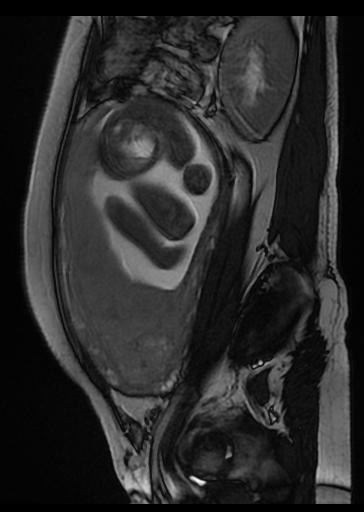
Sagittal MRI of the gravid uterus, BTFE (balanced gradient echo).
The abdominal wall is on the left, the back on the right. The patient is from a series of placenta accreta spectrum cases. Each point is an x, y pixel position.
Maternal kidney: (277, 58).
Paraspinal muscle: (311, 99) and (301, 183).
Placenta: (76, 184) and (89, 258).
Iliopsoas muscle: (226, 219) and (230, 324).
Gluteal muscle: (300, 398) and (296, 457).